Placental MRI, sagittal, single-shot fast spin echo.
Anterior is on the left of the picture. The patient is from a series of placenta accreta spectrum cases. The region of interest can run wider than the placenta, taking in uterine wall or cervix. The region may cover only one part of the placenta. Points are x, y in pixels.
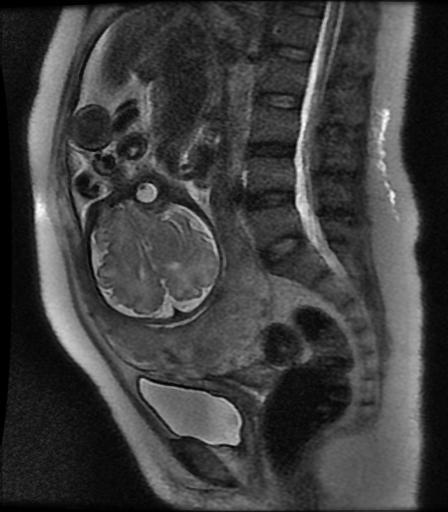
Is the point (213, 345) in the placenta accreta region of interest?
Yes, it is inside.
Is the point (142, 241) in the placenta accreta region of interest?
No, it lies outside the region.
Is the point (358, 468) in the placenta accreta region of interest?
No, it lies outside the region.